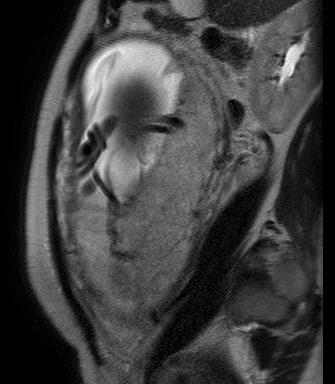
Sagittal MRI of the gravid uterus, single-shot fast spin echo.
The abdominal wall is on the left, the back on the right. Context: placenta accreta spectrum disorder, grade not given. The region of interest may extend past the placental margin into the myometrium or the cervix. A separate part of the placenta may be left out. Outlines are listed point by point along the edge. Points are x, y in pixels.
The region of interest for placenta accreta spans about 65% of the picture's height. It takes up about 11% of the picture's area.
Region of interest for placenta accreta: outline (197, 63) (218, 88) (226, 123) (218, 178) (195, 253) (182, 277) (157, 303) (128, 308) (116, 288) (115, 235) (122, 214) (157, 162) (168, 131) (185, 121) (179, 102).